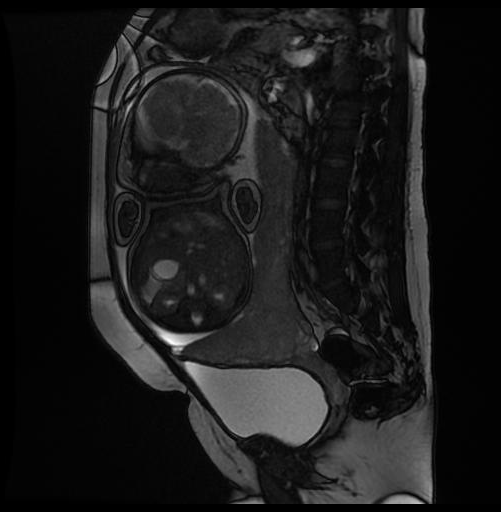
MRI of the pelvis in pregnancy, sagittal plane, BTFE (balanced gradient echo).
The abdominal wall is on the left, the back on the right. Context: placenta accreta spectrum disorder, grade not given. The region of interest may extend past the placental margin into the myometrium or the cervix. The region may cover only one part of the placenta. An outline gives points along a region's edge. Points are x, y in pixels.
The placental region of interest fills about 5% of the picture.
Placental region of interest: outline 260,107 294,148 292,287 317,335 316,352 341,383 342,396 332,398 305,368 226,368 182,355 186,345 235,323 253,295 254,243 265,207.